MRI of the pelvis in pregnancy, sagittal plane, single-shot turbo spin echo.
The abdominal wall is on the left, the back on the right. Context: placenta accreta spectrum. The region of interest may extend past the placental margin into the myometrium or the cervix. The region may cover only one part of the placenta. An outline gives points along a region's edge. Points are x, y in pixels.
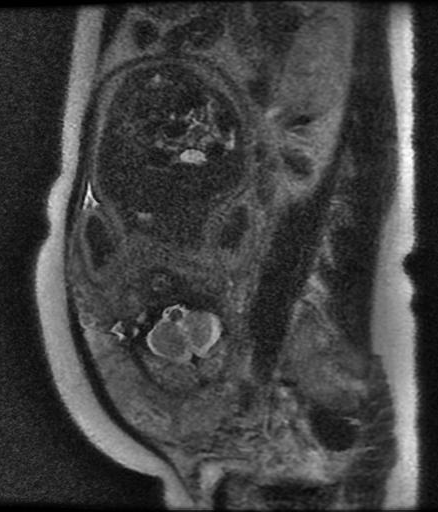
- From top to bottom the placental region of interest covers roughly 40% of the picture.
Position of the placental region of interest: outline (76, 239) (78, 261) (105, 298) (116, 336) (142, 370) (168, 393) (209, 395) (243, 363) (262, 386) (266, 405) (269, 426) (260, 450) (239, 453) (191, 448) (121, 412) (89, 358) (70, 296).